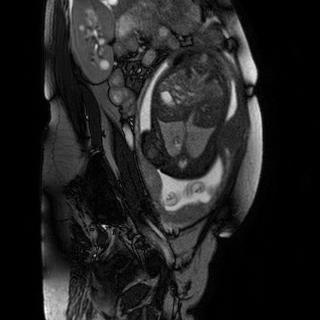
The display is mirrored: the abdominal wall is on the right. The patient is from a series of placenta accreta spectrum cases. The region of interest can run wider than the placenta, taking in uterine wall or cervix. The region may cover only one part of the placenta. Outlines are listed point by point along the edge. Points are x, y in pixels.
Sagittal MRI of the gravid uterus, balanced steady-state free precession, slices from one side toward the other.
Image 1: region of interest for placenta accreta, outline 137,145 134,146 135,158 143,186 156,209 161,226 167,233 175,234 207,214 213,203 188,205 177,211 163,210 158,203 160,180 157,172 142,156.
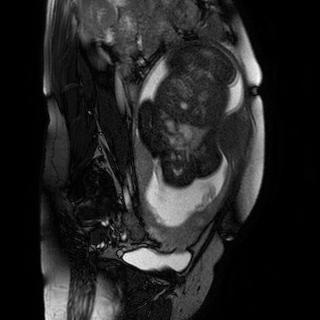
Image 2: region of interest, outline 135,137 133,138 134,184 144,224 151,238 161,243 162,251 170,253 174,248 177,251 183,251 195,241 224,202 237,169 234,159 229,155 229,165 224,184 219,195 206,209 196,213 180,227 160,228 151,217 143,192 152,172 151,157 139,139.
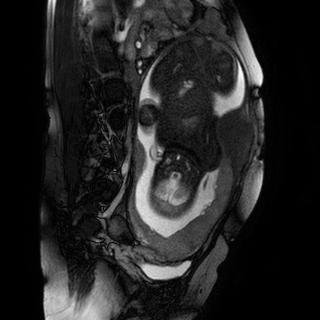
Image 3: region of interest, outline 135,140 133,143 132,185 126,205 128,223 133,234 140,241 134,247 140,255 153,262 172,263 188,259 206,240 218,217 227,207 235,190 239,172 234,163 226,156 218,171 215,200 196,219 170,237 163,239 147,227 136,211 135,183 141,175 144,150.
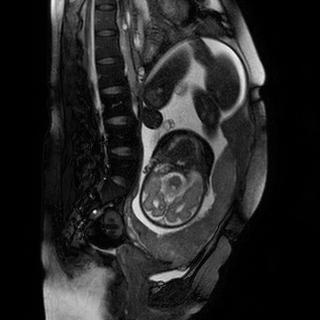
Image 4: region of interest, outline 229,147 214,168 212,207 195,224 175,234 159,236 145,228 130,210 127,232 133,241 119,245 115,251 127,273 135,278 175,268 196,256 209,243 229,211 238,177 242,173 237,157.
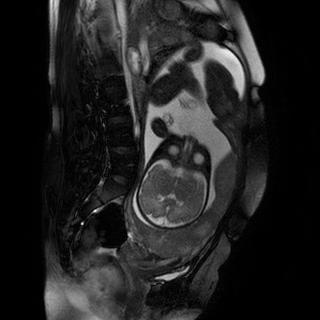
Image 5: region of interest, outline 232,152 214,175 216,198 207,212 188,227 157,230 147,226 133,213 128,192 124,198 128,237 119,249 128,271 141,276 180,266 197,254 224,217 239,183 239,159.
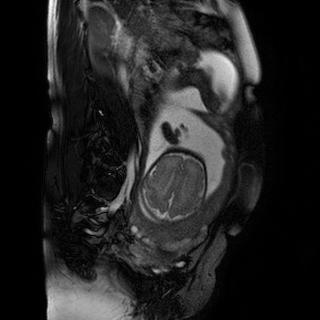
Image 6: region of interest, outline 226,146 221,152 226,161 223,179 204,206 190,219 167,227 152,222 141,215 135,199 130,227 136,239 130,247 134,251 129,258 135,265 165,265 206,237 207,225 229,193 235,173 232,152.